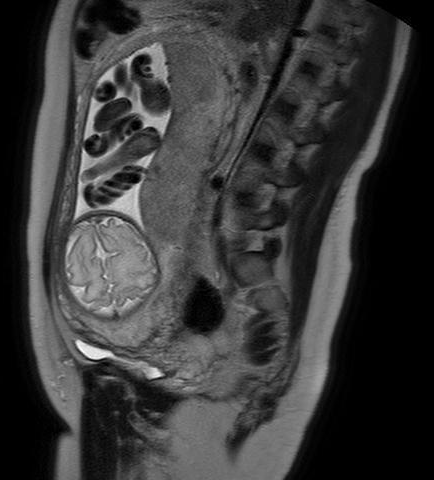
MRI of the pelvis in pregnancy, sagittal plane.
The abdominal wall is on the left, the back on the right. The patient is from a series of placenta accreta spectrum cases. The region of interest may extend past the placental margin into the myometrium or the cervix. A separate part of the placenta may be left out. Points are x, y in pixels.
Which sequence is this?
Single-shot fast spin echo.
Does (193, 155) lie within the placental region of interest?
Yes.
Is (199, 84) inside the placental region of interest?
Yes.
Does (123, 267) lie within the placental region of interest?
No.